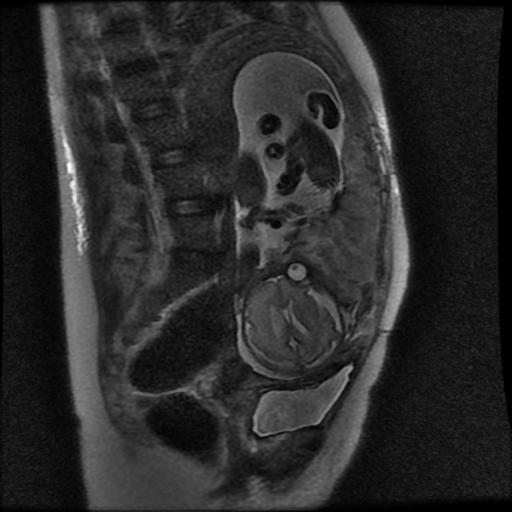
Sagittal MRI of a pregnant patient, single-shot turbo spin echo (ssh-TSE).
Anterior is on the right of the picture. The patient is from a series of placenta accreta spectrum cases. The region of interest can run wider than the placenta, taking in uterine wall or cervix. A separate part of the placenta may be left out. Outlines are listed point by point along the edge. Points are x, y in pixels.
From top to bottom the placental region of interest covers roughly 40% of the picture. It fills about 4% of the picture.
Position of the placental region of interest: outline 377,182 353,188 342,195 333,213 298,223 296,228 295,248 306,254 330,280 338,286 354,307 365,297 367,298 358,309 352,332 341,348 324,368 292,383 264,379 249,372 238,357 225,365 217,379 217,393 222,397 258,386 281,385 306,381 334,369 356,352 370,316 377,291 378,272 383,263 385,252 387,212.